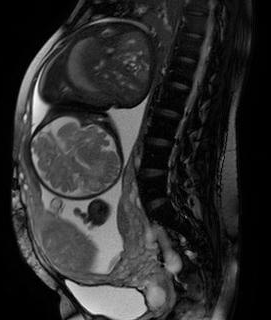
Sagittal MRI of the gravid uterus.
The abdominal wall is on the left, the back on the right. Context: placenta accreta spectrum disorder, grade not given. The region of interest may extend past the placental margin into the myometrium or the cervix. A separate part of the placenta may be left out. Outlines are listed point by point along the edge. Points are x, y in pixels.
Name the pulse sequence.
BTFE (balanced gradient echo).
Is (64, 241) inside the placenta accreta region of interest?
Yes, it is inside.
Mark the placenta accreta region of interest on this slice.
Placenta accreta region of interest: outline (57, 222) (72, 225) (93, 246) (93, 261) (87, 272) (109, 275) (110, 282) (82, 284) (62, 276) (49, 265) (42, 256) (36, 239) (43, 227).